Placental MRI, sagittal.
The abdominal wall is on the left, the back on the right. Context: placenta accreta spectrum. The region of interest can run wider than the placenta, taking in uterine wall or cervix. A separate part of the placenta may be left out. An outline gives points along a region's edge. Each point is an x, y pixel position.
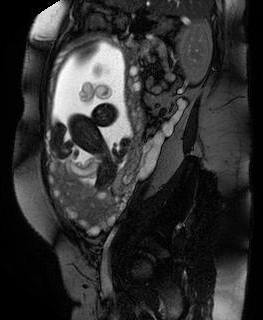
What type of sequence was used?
Balanced steady-state free precession.
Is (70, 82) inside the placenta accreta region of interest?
No, it lies outside the region.
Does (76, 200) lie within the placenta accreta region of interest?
Yes, it lies within the region.
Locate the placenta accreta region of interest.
Placenta accreta region of interest: outline 55,164 59,164 80,182 100,191 108,190 124,169 134,169 134,184 126,198 124,209 103,233 87,235 82,227 61,211 50,193 47,181 50,168.